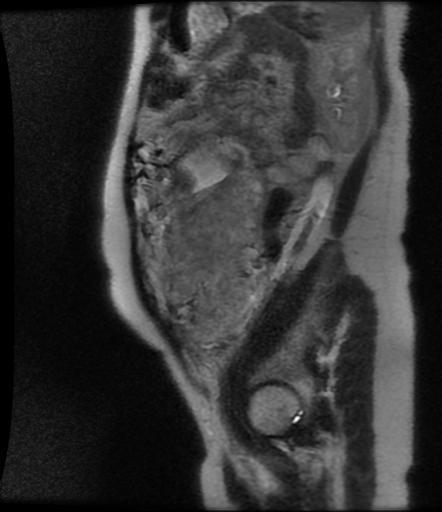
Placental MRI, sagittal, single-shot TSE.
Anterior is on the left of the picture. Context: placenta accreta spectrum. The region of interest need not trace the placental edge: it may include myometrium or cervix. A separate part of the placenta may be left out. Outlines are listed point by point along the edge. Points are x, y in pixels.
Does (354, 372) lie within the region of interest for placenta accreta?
No, it lies outside the region.
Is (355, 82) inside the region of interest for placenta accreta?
No, it is outside.
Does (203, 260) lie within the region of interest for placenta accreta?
Yes, it lies within the region.
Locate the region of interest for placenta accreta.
Region of interest for placenta accreta: outline 251,170 266,183 266,297 245,330 218,344 188,339 159,314 141,278 134,244 139,221 156,207.